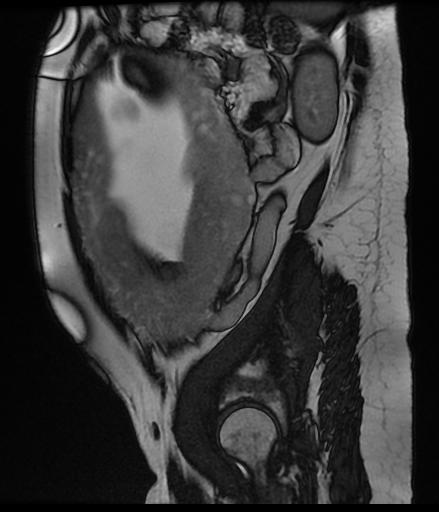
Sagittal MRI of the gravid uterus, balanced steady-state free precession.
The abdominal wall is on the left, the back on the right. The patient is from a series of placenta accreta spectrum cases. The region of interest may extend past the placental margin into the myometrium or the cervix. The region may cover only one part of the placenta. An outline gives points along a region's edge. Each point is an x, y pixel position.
Position of the region of interest for placenta accreta: outline (184, 58) (220, 98) (256, 193) (208, 324) (193, 340) (162, 350) (143, 346) (100, 290) (78, 227) (93, 204) (112, 204) (144, 271) (163, 284) (182, 274) (195, 186) (183, 163) (189, 122) (177, 69).
The region takes up about 9% of the picture's area. It spans about 55% of the picture's height.